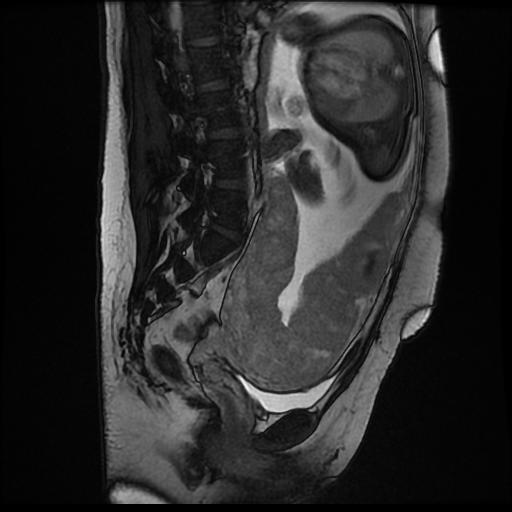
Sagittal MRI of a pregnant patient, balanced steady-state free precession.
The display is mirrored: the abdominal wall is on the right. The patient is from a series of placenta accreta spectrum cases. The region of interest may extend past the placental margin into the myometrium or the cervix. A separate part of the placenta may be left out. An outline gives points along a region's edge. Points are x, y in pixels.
Placental region of interest: outline 274,174 267,176 263,207 228,282 221,322 237,370 260,388 296,392 320,382 363,325 413,201 405,193 386,194 341,253 307,277 305,296 284,326 276,301 291,278 298,217.
From top to bottom the region covers roughly 45% of the picture.